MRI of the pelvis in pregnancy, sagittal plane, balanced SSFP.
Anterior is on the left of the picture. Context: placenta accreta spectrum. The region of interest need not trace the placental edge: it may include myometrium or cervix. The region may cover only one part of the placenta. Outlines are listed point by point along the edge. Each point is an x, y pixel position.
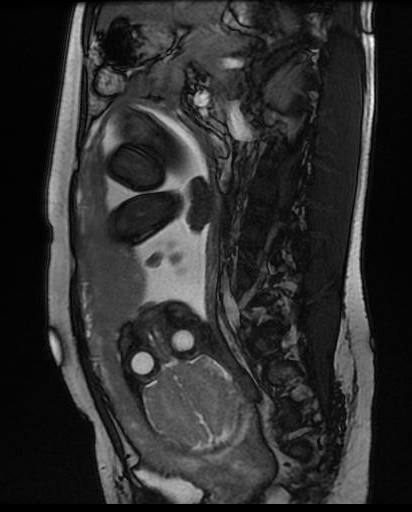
Placental region of interest: outline (97, 136) (97, 180) (106, 231) (141, 269) (137, 287) (113, 333) (114, 358) (129, 397) (159, 444) (187, 459) (227, 459) (240, 453) (254, 431) (257, 415) (269, 439) (275, 469) (250, 483) (215, 488) (149, 468) (120, 424) (96, 373) (78, 254) (77, 176) (82, 157).
The region spans about 70% of the picture's height. It takes up about 6% of the picture's area.